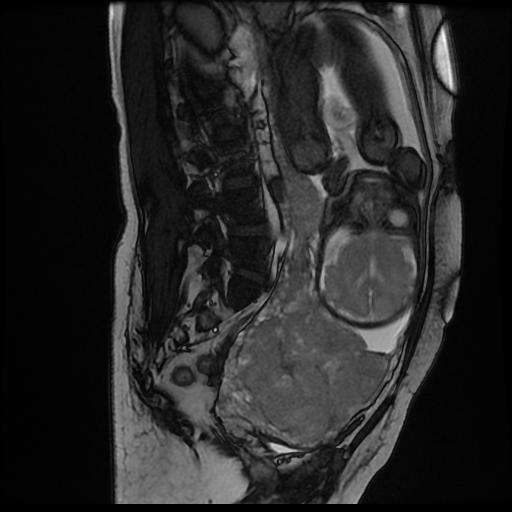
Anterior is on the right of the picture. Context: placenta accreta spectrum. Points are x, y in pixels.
MRI of the pelvis in pregnancy, sagittal plane, balanced turbo field echo.
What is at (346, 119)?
Amniotic fluid.
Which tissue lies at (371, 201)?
Fetal face or neck.
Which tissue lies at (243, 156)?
Maternal vertebral body.
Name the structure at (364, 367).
Placenta.